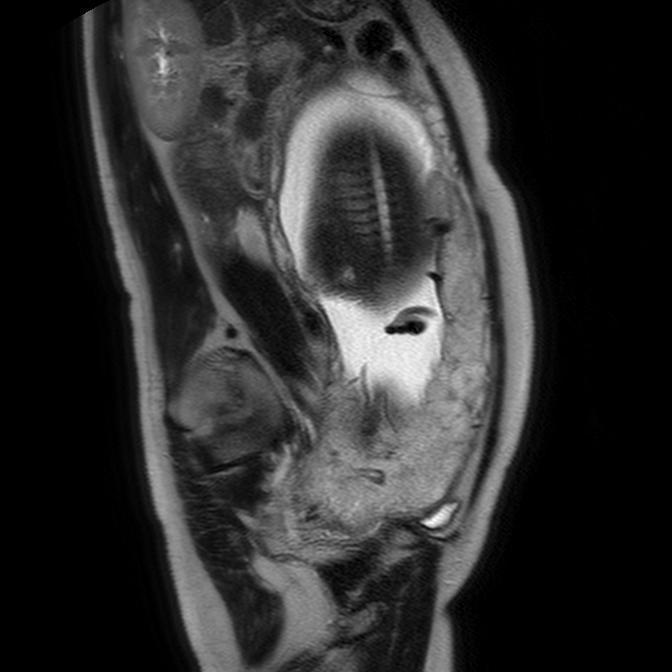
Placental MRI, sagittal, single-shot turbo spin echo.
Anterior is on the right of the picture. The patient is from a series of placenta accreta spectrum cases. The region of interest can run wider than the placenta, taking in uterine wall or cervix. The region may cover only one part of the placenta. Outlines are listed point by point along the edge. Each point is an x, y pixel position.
The placental region of interest spans about 55% of the picture's height.
{"placental region of interest": "outline 453,181 445,185 451,348 427,406 404,443 367,453 360,442 360,402 331,355 320,425 291,463 281,492 280,515 301,538 350,531 376,519 425,515 454,489 471,458 491,370 488,298 476,208"}